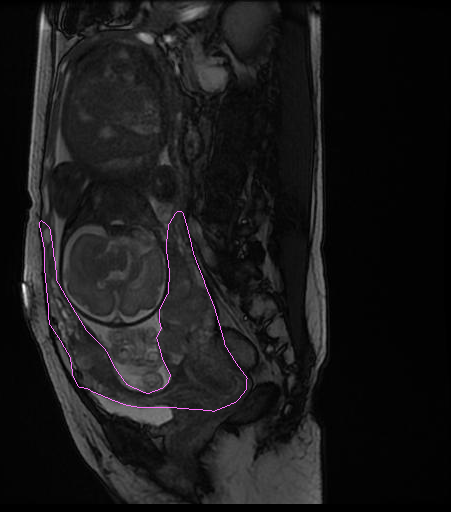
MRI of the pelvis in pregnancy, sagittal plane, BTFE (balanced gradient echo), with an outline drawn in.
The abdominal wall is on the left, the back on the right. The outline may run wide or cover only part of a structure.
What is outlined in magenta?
The placenta accreta region of interest. From top to bottom the region covers roughly 40% of the picture.